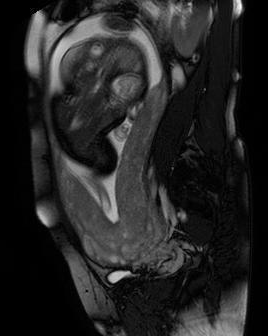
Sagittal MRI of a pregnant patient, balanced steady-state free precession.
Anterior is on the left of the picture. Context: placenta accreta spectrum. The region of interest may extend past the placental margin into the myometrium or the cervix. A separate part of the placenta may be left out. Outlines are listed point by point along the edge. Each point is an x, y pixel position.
- From top to bottom the placental region of interest covers roughly 55% of the picture.
Position of the placental region of interest: outline (163, 80) (162, 111) (149, 141) (143, 172) (165, 232) (141, 260) (129, 266) (102, 266) (89, 257) (61, 205) (57, 154) (104, 219) (115, 225) (119, 221) (116, 177) (121, 158) (140, 112).